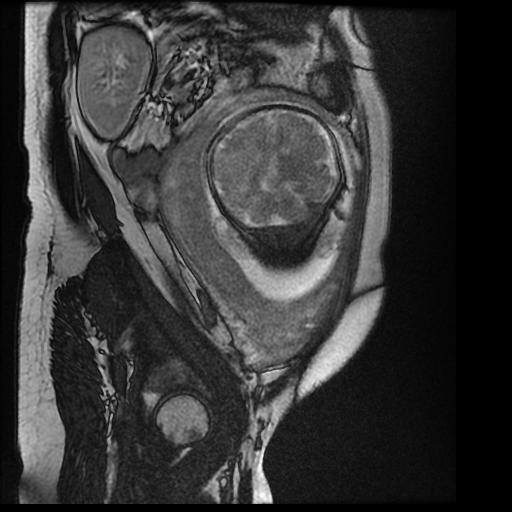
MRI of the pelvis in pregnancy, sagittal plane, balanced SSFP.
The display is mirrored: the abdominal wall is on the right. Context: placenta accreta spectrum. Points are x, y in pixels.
Position of the maternal bowel: (228, 51) and (136, 171).
Position of the fetal brain: (296, 147) and (280, 201).
Position of the placenta: (192, 175) and (250, 303).
Position of the subcutaneous fat: (330, 359).
Position of the hip or thigh muscle: (186, 477).